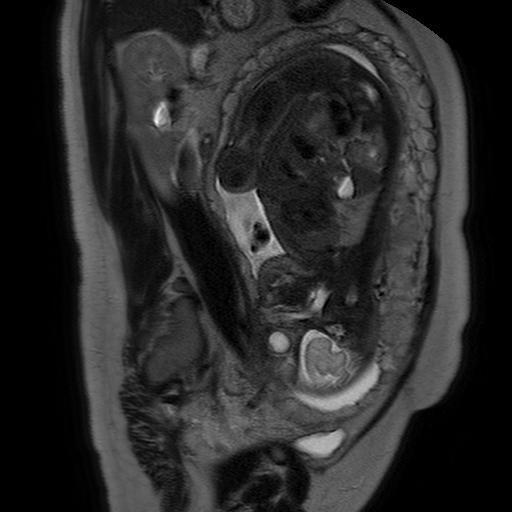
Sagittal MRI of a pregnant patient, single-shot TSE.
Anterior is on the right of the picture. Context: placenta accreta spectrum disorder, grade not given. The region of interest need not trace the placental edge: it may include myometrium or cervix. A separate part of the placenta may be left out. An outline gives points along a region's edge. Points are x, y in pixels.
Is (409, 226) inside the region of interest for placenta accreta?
Yes.
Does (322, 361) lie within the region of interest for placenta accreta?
No, it is outside.
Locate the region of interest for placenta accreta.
Region of interest for placenta accreta: outline 402,156 387,242 383,376 362,400 337,410 317,410 273,380 246,371 252,393 268,411 287,421 349,421 383,390 406,350 423,293 427,231 425,191 412,160.